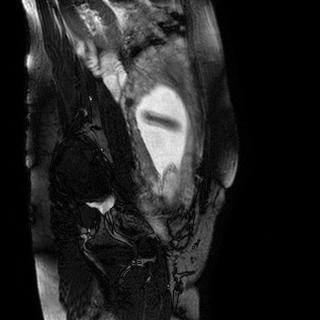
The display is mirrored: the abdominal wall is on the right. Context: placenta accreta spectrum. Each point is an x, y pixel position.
Sagittal MRI of a pregnant patient, BTFE (balanced gradient echo).
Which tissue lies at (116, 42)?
Maternal bowel.
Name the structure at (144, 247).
Femoral head.
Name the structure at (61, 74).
Paraspinal muscle.
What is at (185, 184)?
Placenta.
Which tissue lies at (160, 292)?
Hip or thigh muscle.